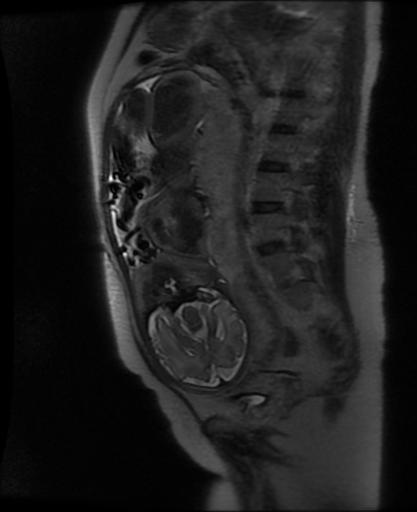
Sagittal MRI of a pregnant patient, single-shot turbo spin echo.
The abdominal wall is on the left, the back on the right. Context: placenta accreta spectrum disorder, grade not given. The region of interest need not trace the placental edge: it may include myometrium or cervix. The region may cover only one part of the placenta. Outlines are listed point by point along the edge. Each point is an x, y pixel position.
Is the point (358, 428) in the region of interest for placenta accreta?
No.
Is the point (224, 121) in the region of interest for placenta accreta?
Yes, it lies within the region.
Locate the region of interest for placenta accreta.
Region of interest for placenta accreta: outline 208,69 233,94 249,125 242,221 257,279 278,318 273,347 255,369 249,369 247,323 207,230 212,198 199,165.